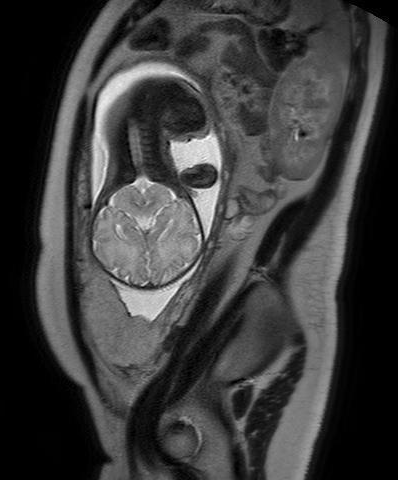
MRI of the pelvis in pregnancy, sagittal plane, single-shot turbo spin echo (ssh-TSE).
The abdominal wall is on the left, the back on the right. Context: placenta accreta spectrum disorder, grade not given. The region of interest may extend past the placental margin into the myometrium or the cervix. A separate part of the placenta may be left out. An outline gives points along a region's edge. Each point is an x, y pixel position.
Position of the placental region of interest: outline 86,217 83,237 93,261 117,291 129,316 150,322 187,286 194,287 182,314 168,328 152,367 141,375 122,375 105,365 81,322 78,264.
Measurements: The region fills about 4% of the picture. It is at most about 35% as thick as it is long.